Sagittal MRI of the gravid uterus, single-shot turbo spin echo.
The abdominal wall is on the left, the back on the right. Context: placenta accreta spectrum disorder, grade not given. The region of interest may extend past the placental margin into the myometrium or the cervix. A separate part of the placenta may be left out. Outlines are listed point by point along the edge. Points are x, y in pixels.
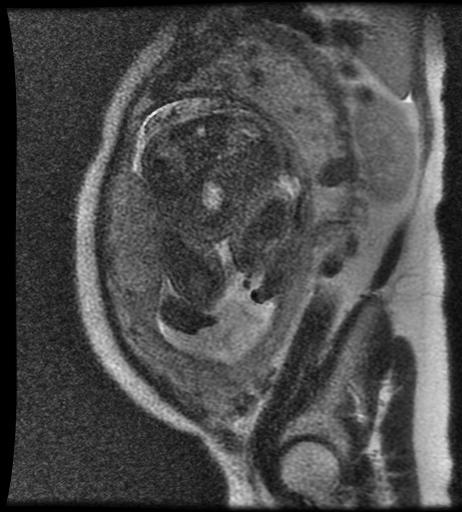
Region of interest for placenta accreta: outline (122, 248) (132, 248) (149, 271) (153, 319) (185, 355) (246, 359) (265, 350) (277, 333) (278, 364) (258, 402) (237, 416) (198, 410) (139, 354) (113, 294) (112, 249).
Measurements: From top to bottom the region covers roughly 35% of the picture.